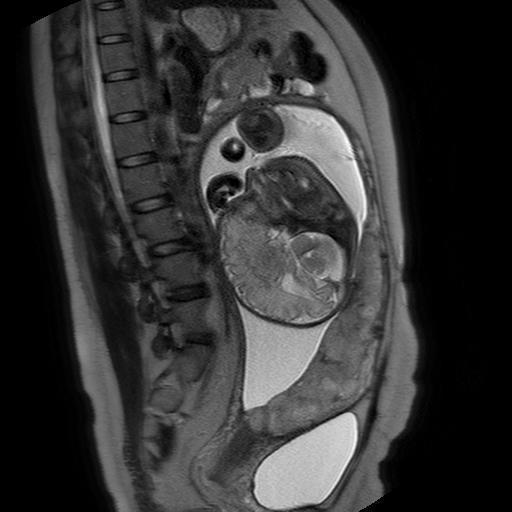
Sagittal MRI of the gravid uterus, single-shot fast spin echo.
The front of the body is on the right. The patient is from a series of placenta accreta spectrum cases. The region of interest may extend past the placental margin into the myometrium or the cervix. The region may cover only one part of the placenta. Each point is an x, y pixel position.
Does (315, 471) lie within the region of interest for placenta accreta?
No, it is outside.
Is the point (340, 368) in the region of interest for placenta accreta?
Yes, it lies within the region.